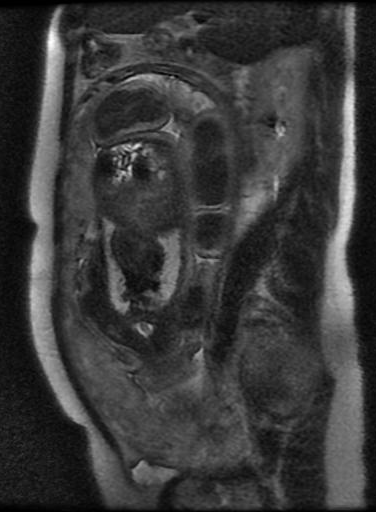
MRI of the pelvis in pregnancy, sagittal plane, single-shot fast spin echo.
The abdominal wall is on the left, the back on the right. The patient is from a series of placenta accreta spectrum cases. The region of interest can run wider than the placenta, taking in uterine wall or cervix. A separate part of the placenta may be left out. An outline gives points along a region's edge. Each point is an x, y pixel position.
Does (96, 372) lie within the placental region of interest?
Yes, it is inside.
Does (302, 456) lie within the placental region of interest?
No, it lies outside the region.
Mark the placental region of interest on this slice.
Placental region of interest: outline (77, 118) (89, 135) (85, 174) (88, 210) (77, 226) (73, 266) (73, 300) (84, 332) (148, 403) (196, 412) (224, 407) (199, 447) (176, 463) (152, 463) (108, 426) (79, 375) (64, 330) (57, 289) (59, 240) (68, 151).